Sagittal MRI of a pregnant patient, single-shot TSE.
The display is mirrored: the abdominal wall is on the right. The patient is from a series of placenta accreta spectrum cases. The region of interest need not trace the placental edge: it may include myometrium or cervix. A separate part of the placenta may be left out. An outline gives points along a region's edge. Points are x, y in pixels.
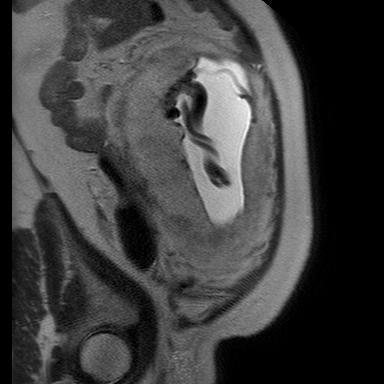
From top to bottom the placental region of interest covers roughly 65% of the picture. It takes up about 14% of the picture's area.
Placental region of interest: outline 160,47 152,47 117,83 109,108 110,151 151,225 161,282 175,292 232,289 256,273 271,239 279,182 275,138 266,120 257,117 244,149 244,212 230,228 209,225 185,167 181,130 166,117 163,98 193,64 193,53.